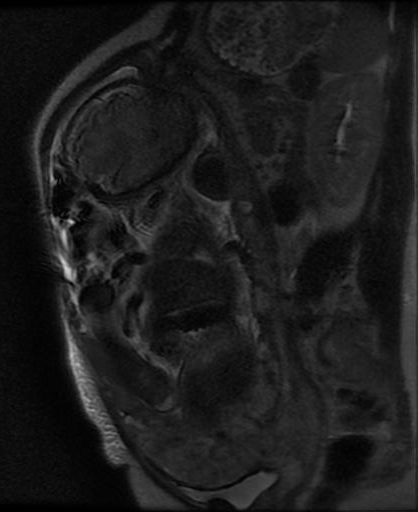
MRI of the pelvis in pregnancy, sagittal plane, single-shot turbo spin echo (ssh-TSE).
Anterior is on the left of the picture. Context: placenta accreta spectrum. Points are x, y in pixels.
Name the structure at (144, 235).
Fetal face or neck.
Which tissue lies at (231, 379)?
Fetal trunk.
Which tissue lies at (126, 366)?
Fetal limb.